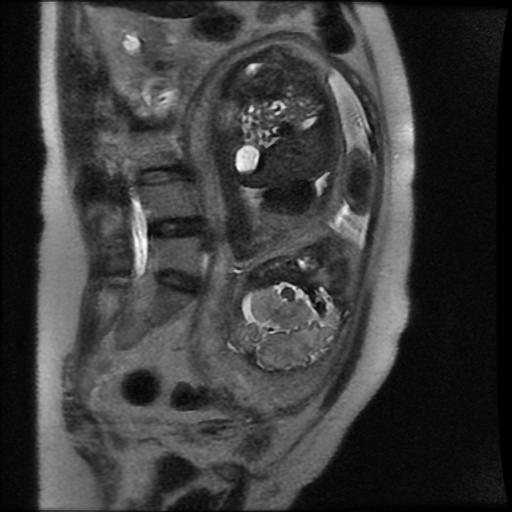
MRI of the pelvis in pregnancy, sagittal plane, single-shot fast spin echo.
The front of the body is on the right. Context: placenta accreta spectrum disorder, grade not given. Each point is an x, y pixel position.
Paraspinal muscle: (81, 123).
Maternal vertebral body: (144, 151).
Fetal trunk: (285, 173).
Subcutaneous fat: (67, 269), (387, 320) and (62, 468).
Myometrium: (220, 271) and (245, 386).